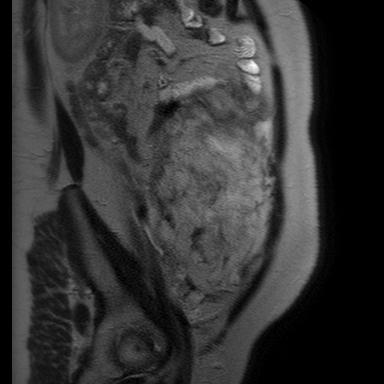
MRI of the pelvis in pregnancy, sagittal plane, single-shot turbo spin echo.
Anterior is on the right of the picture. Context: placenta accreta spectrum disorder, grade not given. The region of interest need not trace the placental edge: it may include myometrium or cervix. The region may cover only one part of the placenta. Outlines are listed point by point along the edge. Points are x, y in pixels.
Placental region of interest: outline 225,90 195,96 174,109 153,151 150,223 161,241 172,296 192,317 208,316 233,293 261,255 268,221 272,155 263,137 246,129 268,111.
From top to bottom the region covers roughly 60% of the picture.